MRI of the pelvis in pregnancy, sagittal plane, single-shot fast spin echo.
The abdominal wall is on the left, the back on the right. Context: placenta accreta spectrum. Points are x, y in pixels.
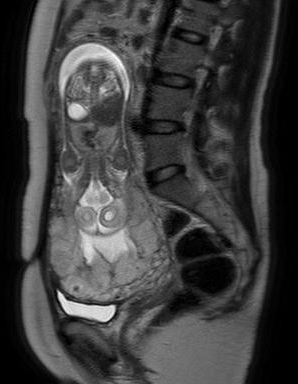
Position of the amniotic fluid: (91, 51).
Position of the maternal vertebral body: (169, 103) and (160, 150).
Position of the placenta: (60, 208).
Position of the rectum or sigmoid colon: (206, 272).
Position of the gluteal muscle: (189, 345).